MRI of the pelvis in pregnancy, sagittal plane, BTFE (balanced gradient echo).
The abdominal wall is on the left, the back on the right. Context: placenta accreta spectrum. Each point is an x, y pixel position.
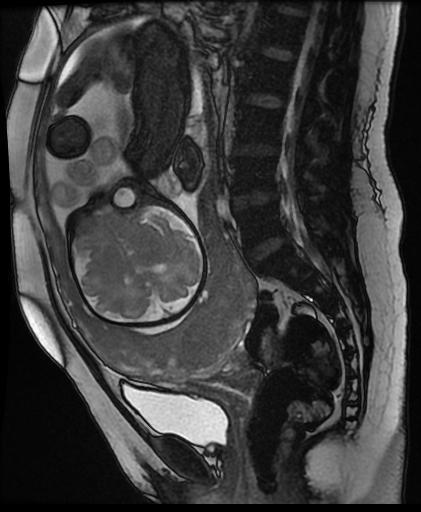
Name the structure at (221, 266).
Placenta.
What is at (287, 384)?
Rectum or sigmoid colon.
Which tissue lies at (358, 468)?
Subcutaneous fat.
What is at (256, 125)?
Maternal vertebral body.
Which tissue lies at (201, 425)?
Maternal bladder.